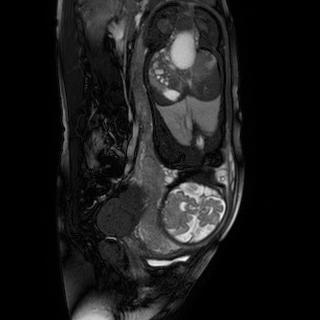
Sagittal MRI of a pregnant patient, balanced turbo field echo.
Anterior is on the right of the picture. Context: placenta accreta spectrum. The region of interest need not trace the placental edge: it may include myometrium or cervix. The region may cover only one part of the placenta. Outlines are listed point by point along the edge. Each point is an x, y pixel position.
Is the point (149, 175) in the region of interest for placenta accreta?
Yes.
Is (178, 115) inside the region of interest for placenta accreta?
No, it is outside.
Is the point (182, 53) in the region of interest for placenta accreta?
No, it is outside.
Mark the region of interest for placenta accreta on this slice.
Region of interest for placenta accreta: outline 140,36 133,50 132,97 140,136 136,175 144,190 146,209 135,232 148,251 159,257 175,256 180,248 166,239 155,225 163,178 150,147 150,112 141,86.